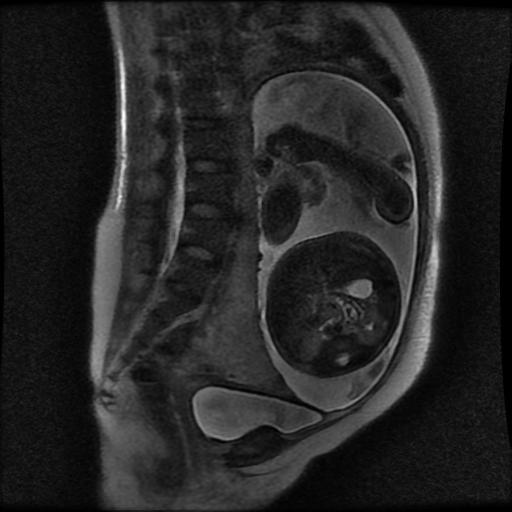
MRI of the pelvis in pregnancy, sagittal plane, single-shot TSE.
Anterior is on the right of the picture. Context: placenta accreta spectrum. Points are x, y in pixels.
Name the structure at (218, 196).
Maternal vertebral body.
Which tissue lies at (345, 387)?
Amniotic fluid.
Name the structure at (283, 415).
Maternal bladder.
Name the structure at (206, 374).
Cervix.
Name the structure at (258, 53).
Maternal bowel.